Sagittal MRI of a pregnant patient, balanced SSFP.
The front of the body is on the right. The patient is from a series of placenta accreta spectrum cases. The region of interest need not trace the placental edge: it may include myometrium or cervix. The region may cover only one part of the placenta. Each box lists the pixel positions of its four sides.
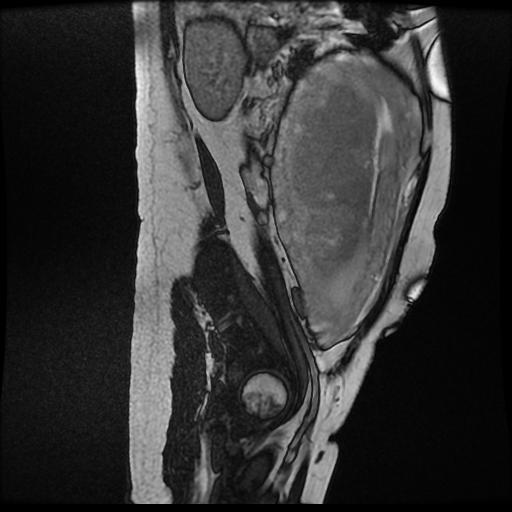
The placenta accreta region of interest takes up about 12% of the picture's area. It spans about 60% of the picture's height.
{"placenta accreta region of interest": "box left=271, top=49, right=428, bottom=348"}